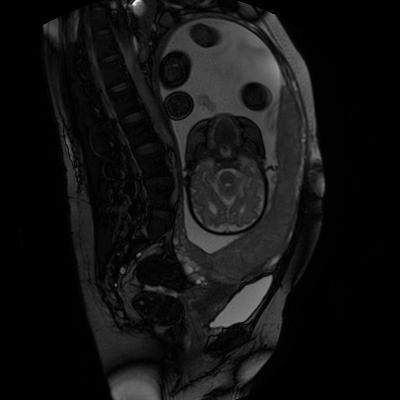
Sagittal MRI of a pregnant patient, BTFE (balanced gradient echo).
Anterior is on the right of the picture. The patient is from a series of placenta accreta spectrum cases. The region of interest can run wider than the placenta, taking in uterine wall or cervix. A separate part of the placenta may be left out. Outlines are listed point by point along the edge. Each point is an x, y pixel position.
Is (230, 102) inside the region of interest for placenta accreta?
No.
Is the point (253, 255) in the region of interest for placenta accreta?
Yes.
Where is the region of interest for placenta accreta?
Region of interest for placenta accreta: outline (291, 87) (282, 89) (280, 95) (276, 144) (279, 183) (265, 219) (243, 237) (208, 253) (186, 240) (178, 205) (173, 248) (190, 279) (199, 285) (187, 289) (183, 300) (191, 315) (201, 322) (216, 314) (240, 285) (273, 267) (292, 237) (302, 178) (305, 124) (302, 105).